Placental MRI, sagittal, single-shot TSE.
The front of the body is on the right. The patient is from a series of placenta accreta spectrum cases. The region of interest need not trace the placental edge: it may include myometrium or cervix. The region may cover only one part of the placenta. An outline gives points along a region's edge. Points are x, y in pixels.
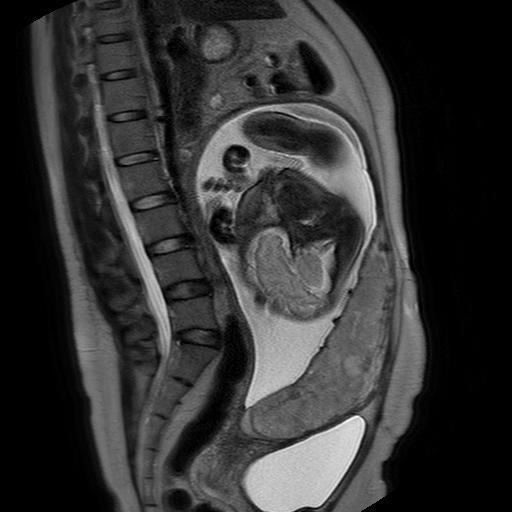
{"placental region of interest": "outline 381,222 368,248 355,295 310,370 282,392 250,408 236,408 192,467 194,489 221,500 256,458 349,415 372,399 385,369 394,306 388,243"}
The region fills about 6% of the picture. At its thickest the region measures about 20% of its long extent.